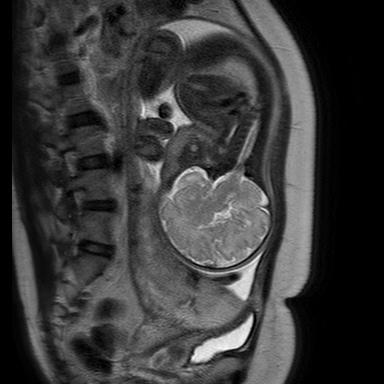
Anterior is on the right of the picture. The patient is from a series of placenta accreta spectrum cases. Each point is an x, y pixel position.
Placental MRI, sagittal, single-shot turbo spin echo.
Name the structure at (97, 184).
Maternal vertebral body.
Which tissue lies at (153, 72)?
Fetal limb.
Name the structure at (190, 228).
Fetal brain.
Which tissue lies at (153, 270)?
Placenta.
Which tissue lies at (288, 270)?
Subcutaneous fat.